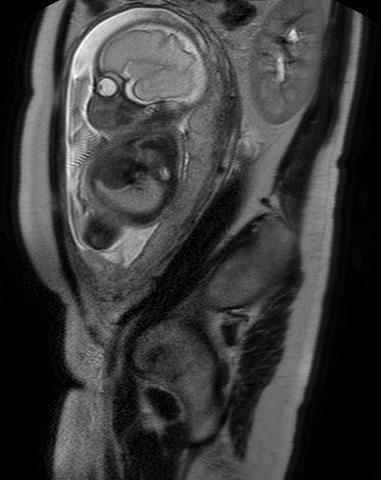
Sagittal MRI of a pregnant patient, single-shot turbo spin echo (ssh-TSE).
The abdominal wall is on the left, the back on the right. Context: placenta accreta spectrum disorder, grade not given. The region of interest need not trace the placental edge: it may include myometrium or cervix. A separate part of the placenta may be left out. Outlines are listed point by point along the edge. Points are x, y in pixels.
Placental region of interest: outline 214,34 229,59 239,105 239,128 227,171 176,254 153,282 130,297 107,298 126,281 165,214 187,186 191,122 212,89 216,69.
- The region is at most about 15% as thick as it is long.
- It spans about 55% of the picture's height.